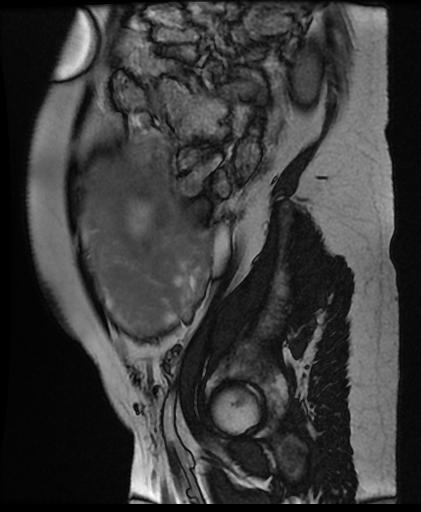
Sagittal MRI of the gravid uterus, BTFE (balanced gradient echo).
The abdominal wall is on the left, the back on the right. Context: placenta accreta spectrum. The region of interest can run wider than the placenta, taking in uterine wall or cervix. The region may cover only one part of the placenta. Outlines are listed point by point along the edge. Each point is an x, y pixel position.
Placental region of interest: outline (100, 154) (131, 158) (144, 189) (123, 209) (130, 235) (147, 242) (164, 186) (193, 223) (209, 225) (212, 249) (192, 320) (136, 336) (115, 315) (82, 231) (86, 169).
At its thickest the region measures about 45% of its long extent.